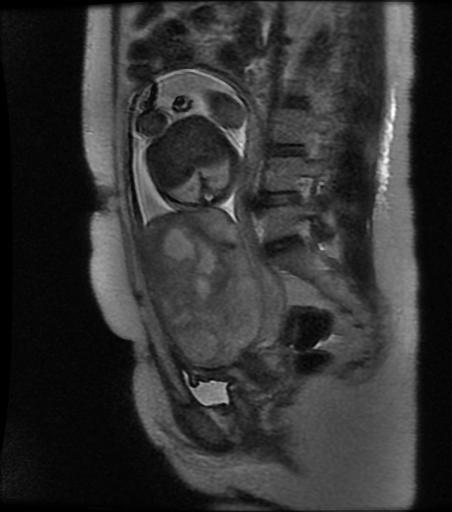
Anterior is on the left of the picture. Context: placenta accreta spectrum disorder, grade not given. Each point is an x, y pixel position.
MRI of the pelvis in pregnancy, sagittal plane, single-shot turbo spin echo (ssh-TSE).
{"amniotic fluid": "(193, 82)", "fetal trunk": "(171, 161)", "placenta": "(181, 246) and (182, 297)", "rectum or sigmoid colon": "(305, 327)", "subcutaneous fat": "(393, 462)"}